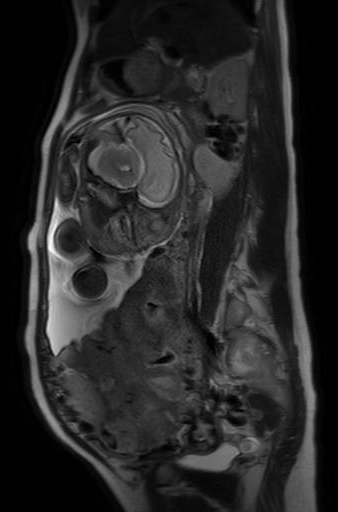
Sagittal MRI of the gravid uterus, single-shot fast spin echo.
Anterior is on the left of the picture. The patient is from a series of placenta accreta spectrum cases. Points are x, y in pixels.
Position of the maternal bowel: (202, 44).
Position of the paraspinal muscle: (266, 169) and (268, 257).
Position of the maternal kidney: (216, 173).
Position of the iliopsoas muscle: (218, 234).
Position of the amniotic fluid: (64, 318).
Position of the placenta: (153, 338).
Position of the myometrium: (169, 448).